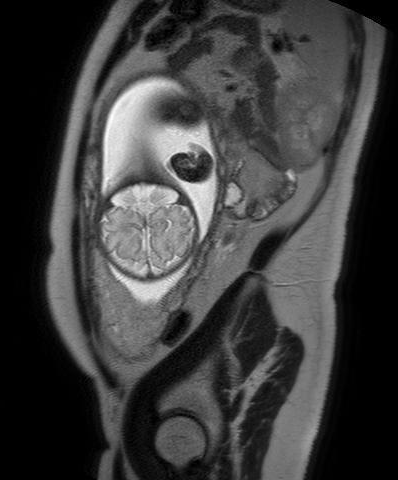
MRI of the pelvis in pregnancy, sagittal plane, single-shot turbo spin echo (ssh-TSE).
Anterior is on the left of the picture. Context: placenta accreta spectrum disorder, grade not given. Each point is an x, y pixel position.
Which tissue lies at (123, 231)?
Fetal brain.
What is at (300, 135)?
Maternal kidney.
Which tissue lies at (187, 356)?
Hip bone.
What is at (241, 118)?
Maternal bowel.
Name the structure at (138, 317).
Placenta.